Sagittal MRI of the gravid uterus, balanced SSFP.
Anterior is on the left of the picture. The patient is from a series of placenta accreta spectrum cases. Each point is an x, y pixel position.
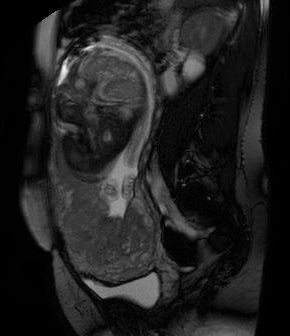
Position of the paraspinal muscle: (233, 78).
Position of the fetal trunk: (118, 80).
Position of the placenta: (75, 221).
Position of the rectum or sigmoid colon: (231, 237).
Position of the gluteal muscle: (204, 305).
Position of the pubic bone: (115, 311).